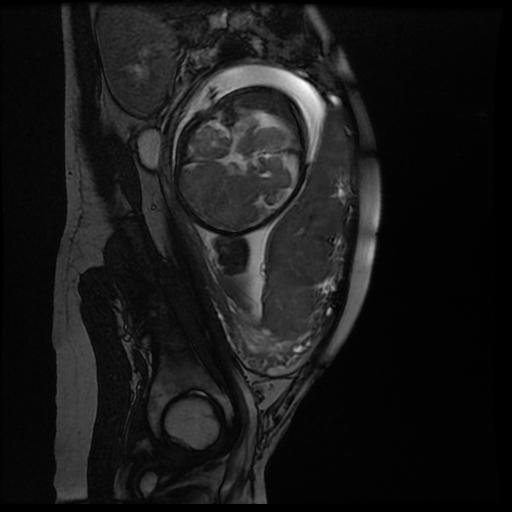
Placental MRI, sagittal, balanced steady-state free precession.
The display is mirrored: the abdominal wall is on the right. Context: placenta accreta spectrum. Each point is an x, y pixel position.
Maternal kidney: (161, 77).
Fetal brain: (227, 202).
Placenta: (317, 269) and (284, 358).
Iliopsoas muscle: (201, 339).
Subcutaneous fat: (81, 397).
Femoral head: (191, 422).
Gluteal muscle: (112, 448).